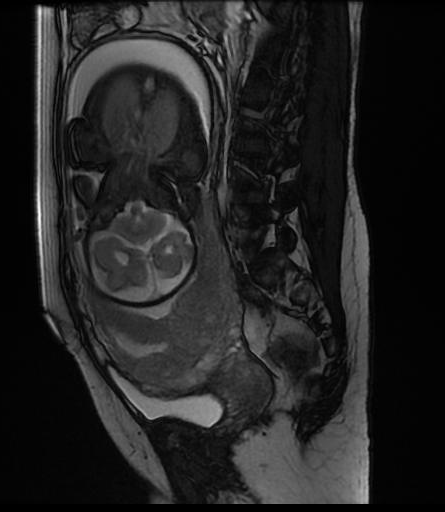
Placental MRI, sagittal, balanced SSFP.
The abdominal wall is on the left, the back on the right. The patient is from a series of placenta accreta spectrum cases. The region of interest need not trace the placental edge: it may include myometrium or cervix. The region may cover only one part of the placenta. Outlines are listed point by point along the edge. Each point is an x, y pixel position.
Region of interest for placenta accreta: outline (214, 191) (238, 288) (243, 346) (272, 386) (267, 399) (237, 408) (206, 392) (165, 402) (139, 391) (112, 365) (76, 285) (76, 268) (108, 306) (155, 320) (166, 316) (199, 274) (199, 213).
The region takes up about 8% of the picture's area.